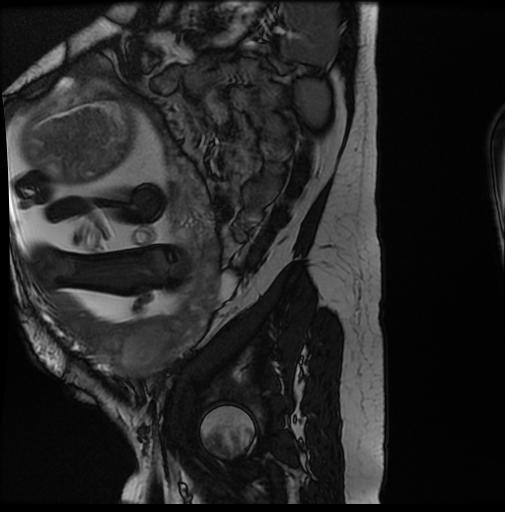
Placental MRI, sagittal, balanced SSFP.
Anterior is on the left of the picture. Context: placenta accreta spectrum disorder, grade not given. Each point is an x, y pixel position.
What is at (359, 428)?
Subcutaneous fat.
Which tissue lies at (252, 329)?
Iliopsoas muscle.
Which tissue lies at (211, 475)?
Hip or thigh muscle.
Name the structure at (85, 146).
Fetal brain.
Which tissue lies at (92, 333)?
Placenta.